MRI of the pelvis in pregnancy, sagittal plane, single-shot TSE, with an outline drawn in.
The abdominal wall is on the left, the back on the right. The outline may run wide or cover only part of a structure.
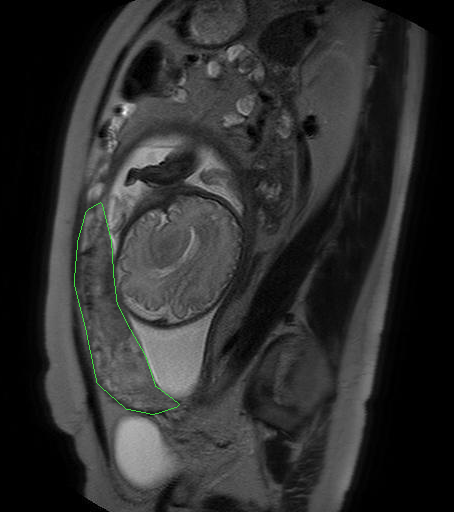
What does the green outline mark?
The region of interest for placenta accreta. It is at most about 25% as thick as it is long. It spans about 40% of the picture's height.